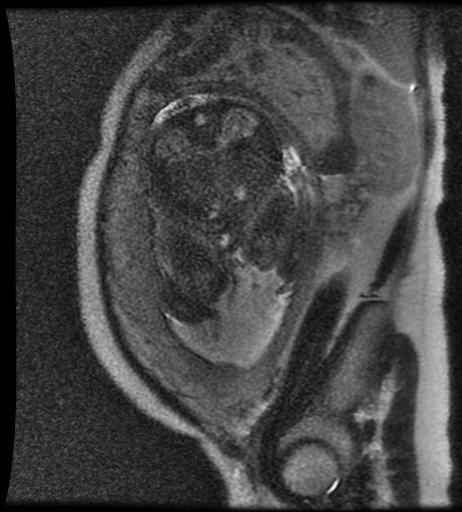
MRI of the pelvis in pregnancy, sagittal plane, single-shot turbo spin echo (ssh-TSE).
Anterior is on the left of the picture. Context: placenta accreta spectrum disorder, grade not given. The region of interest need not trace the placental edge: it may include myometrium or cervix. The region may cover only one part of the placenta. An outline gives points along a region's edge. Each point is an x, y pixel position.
At its thickest the placental region of interest measures about 20% of its long extent. From top to bottom the region covers roughly 50% of the picture.
Placental region of interest: outline 127,170 137,176 149,205 159,298 174,336 191,355 215,366 241,370 285,356 248,425 211,419 133,346 113,294 106,249 111,197.